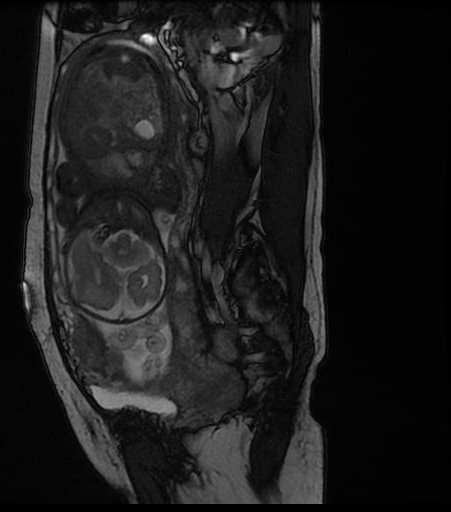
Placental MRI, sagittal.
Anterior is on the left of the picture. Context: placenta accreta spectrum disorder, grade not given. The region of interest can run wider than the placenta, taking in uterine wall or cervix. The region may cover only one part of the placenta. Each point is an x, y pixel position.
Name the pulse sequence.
Balanced steady-state free precession.
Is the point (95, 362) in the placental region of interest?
Yes, it is inside.
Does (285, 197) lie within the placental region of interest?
No, it is outside.